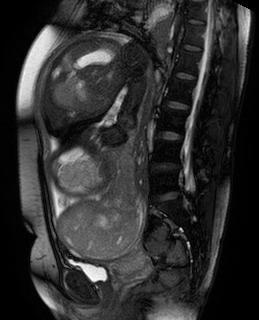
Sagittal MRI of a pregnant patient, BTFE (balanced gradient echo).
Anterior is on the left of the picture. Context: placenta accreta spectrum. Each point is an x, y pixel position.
Position of the subcutaneous fat: (47, 45).
Position of the maternal vertebral body: (170, 120) and (166, 152).
Position of the myometrium: (137, 150).